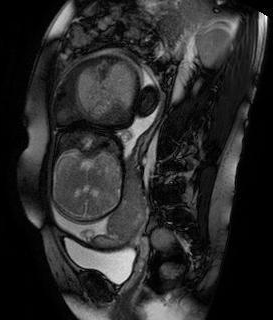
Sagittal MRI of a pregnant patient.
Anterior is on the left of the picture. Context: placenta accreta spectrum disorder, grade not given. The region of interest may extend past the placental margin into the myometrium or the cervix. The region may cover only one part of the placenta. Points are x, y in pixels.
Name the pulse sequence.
BTFE (balanced gradient echo).
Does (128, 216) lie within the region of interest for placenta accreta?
Yes, it is inside.
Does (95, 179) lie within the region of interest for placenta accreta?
No, it lies outside the region.